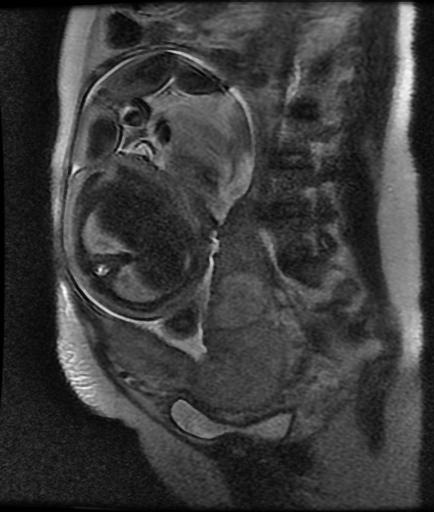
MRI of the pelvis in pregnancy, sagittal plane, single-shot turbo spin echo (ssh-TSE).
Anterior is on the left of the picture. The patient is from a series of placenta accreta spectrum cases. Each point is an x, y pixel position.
Maternal bowel: (130, 34).
Maternal vertebral body: (288, 185).
Fetal brain: (159, 239).
Subcutaneous fat: (396, 247).